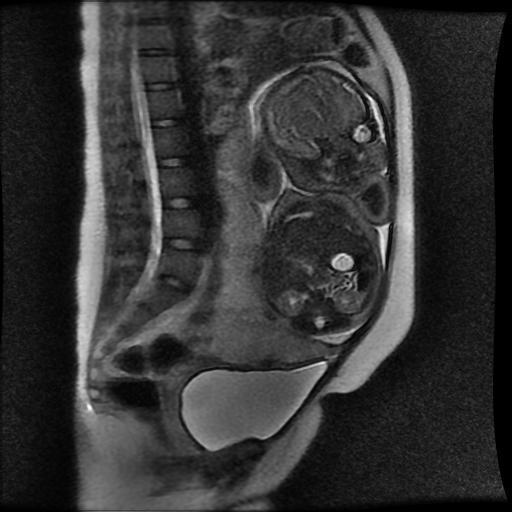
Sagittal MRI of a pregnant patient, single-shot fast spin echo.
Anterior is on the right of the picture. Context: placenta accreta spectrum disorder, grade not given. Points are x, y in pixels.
Position of the maternal vertebral body: (160, 35) and (190, 148).
Position of the placenta: (227, 317).
Position of the myometrium: (275, 355).
Position of the rectum or sigmoid colon: (143, 396).
Position of the maternal bladder: (263, 423).